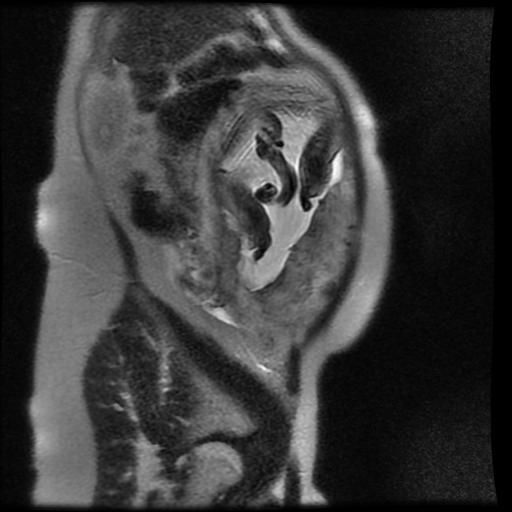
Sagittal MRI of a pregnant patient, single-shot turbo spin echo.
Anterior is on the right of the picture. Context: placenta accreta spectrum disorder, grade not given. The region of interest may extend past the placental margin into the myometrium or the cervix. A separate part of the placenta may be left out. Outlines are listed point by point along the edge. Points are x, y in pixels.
Position of the placenta accreta region of interest: outline 349,174 323,199 269,292 252,292 241,282 233,229 223,283 242,327 261,336 296,337 333,301 353,230.
The region fills about 4% of the picture.